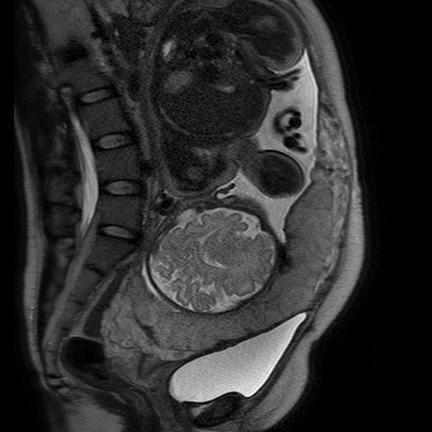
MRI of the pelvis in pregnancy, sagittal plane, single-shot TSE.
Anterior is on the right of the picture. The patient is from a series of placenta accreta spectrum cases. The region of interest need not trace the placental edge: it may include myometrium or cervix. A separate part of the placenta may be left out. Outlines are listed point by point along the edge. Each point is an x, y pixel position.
- The placental region of interest takes up about 9% of the picture's area.
Position of the placental region of interest: outline 321,165 288,218 289,269 258,302 241,311 220,318 166,314 141,281 138,261 108,306 103,326 108,357 124,377 153,390 181,362 270,328 317,300 333,278 348,208 337,179.